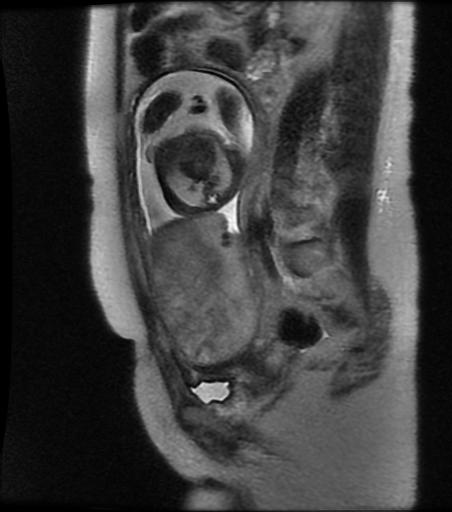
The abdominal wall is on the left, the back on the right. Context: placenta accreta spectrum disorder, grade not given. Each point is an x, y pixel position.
MRI of the pelvis in pregnancy, sagittal plane, single-shot turbo spin echo (ssh-TSE).
{"iliopsoas muscle": "(301, 117)", "paraspinal muscle": "(356, 129) and (350, 221)", "fetal brain": "(193, 155)", "placenta": "(212, 266) and (230, 339)", "rectum or sigmoid colon": "(296, 330)", "gluteal muscle": "(339, 447)", "subcutaneous fat": "(183, 454)"}